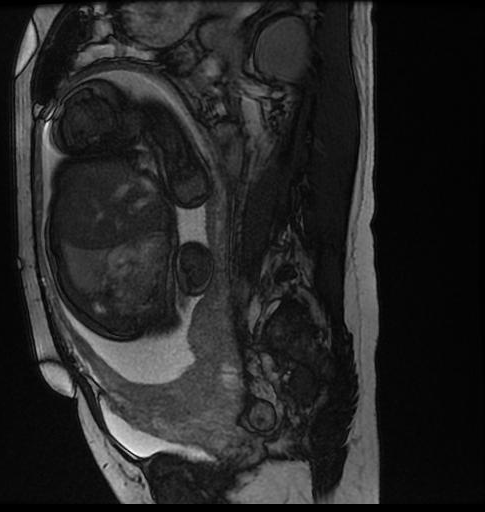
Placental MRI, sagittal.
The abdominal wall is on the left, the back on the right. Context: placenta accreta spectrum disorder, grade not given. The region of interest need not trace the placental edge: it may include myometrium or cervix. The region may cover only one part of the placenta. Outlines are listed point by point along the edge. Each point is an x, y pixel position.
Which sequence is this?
Balanced steady-state free precession.
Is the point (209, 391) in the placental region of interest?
Yes, it lies within the region.
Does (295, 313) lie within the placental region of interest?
No, it is outside.
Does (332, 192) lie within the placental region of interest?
No, it lies outside the region.
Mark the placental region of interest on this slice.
Placental region of interest: outline 230,282 246,397 226,433 212,444 195,445 168,442 126,423 80,368 66,342 68,328 124,381 178,382 199,365 189,332 194,310.